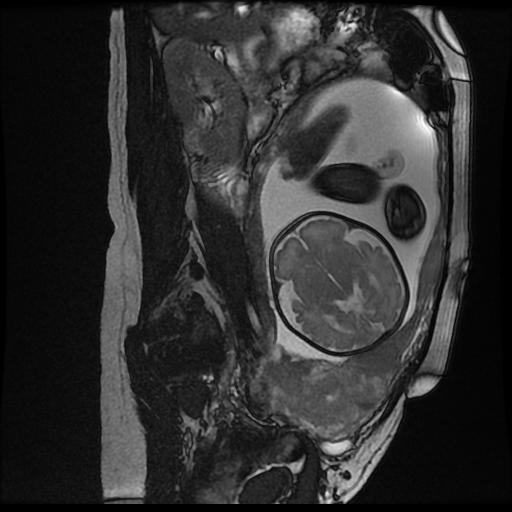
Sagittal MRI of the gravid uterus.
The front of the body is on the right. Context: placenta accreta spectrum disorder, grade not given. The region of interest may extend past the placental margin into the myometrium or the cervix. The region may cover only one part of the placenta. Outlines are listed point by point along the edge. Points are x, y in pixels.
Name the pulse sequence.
Balanced steady-state free precession.
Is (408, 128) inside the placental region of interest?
No, it is outside.
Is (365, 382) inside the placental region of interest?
Yes, it lies within the region.
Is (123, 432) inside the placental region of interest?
No.
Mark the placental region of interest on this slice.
Placental region of interest: outline (443, 222) (426, 257) (417, 311) (406, 325) (385, 344) (336, 365) (292, 362) (273, 345) (250, 379) (250, 404) (259, 416) (333, 441) (354, 434) (382, 405) (419, 355) (442, 261).